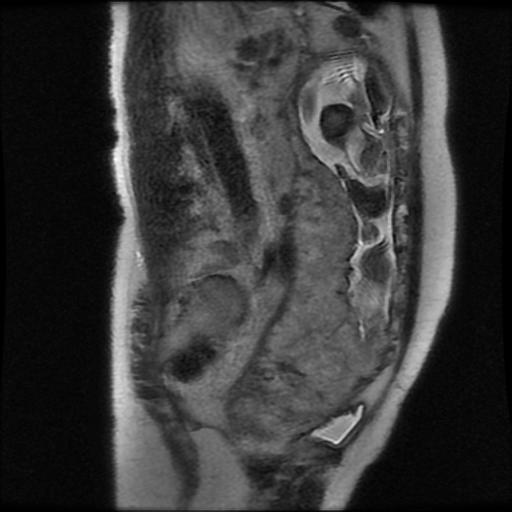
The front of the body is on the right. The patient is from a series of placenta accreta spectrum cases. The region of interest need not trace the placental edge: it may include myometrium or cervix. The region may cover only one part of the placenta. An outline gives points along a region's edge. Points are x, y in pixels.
Placental MRI, sagittal, single-shot fast spin echo.
The region of interest for placenta accreta takes up about 9% of the picture's area.
Position of the region of interest for placenta accreta: outline 298,149 289,290 229,409 235,434 272,449 327,420 389,356 382,326 360,336 352,326 346,277 358,229 351,204 334,175.